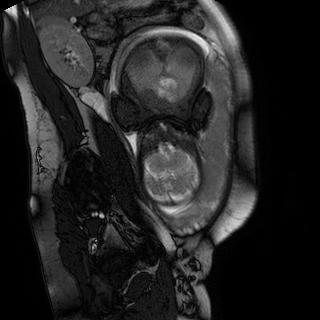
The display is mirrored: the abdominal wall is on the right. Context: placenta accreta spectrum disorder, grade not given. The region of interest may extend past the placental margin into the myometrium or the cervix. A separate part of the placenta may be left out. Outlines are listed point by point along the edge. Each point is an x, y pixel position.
Placental MRI, sagittal, balanced SSFP.
At its thickest the placental region of interest measures about 15% of its long extent. It takes up about 5% of the picture's area.
Position of the placental region of interest: outline 218,44 210,44 210,59 206,64 208,79 216,96 215,114 203,138 207,164 206,189 180,215 167,214 158,208 171,231 177,236 198,231 217,212 227,185 234,112 233,73 225,52.